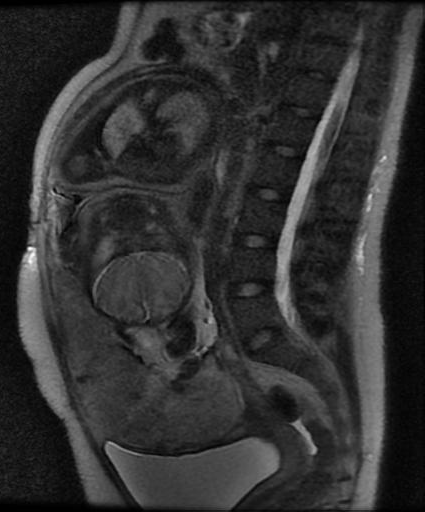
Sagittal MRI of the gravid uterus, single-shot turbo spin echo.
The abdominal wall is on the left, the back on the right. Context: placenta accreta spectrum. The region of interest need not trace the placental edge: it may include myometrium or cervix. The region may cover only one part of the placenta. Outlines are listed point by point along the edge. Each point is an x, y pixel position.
Position of the placental region of interest: outline 52,266 72,279 117,337 162,378 174,381 231,344 255,390 249,420 225,437 178,449 143,449 106,437 87,417 71,375 48,286.
Measurements: At its thickest the region measures about 30% of its long extent.